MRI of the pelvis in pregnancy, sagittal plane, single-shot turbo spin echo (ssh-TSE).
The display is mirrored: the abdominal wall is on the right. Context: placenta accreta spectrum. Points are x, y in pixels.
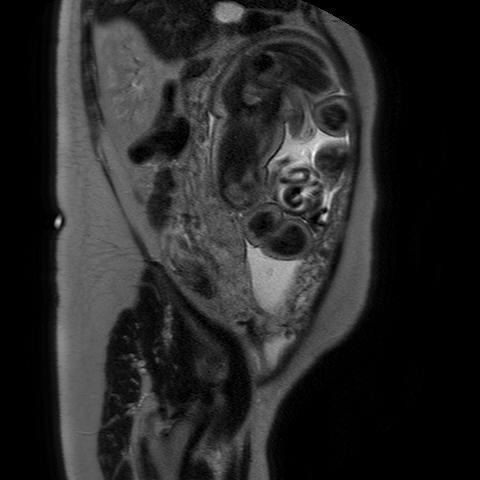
Amniotic fluid: (301, 151) and (273, 275).
Placenta: (223, 255).
Subcutaneous fat: (96, 287) and (85, 380).
Gluteal muscle: (138, 332).
Hip or thigh muscle: (236, 388).